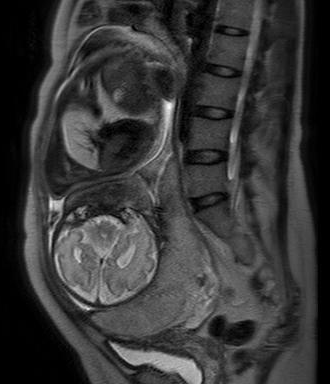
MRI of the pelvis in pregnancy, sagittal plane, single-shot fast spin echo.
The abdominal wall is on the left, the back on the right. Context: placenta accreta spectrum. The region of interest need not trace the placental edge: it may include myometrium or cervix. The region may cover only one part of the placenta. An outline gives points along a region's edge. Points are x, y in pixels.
Measurements: The placenta accreta region of interest fills about 8% of the picture. At its thickest the region measures about 30% of its long extent.
Position of the placenta accreta region of interest: outline 170,161 176,165 185,208 209,251 218,287 216,304 188,332 219,343 219,356 204,363 188,355 110,340 85,317 138,301 152,287 162,266 160,191.